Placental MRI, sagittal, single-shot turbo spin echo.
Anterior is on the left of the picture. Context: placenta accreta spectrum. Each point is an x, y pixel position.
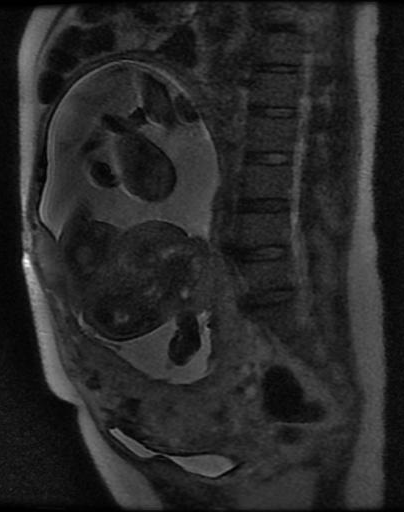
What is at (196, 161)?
Amniotic fluid.
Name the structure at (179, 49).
Maternal bowel.
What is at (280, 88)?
Maternal vertebral body.
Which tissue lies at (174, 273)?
Fetal trunk.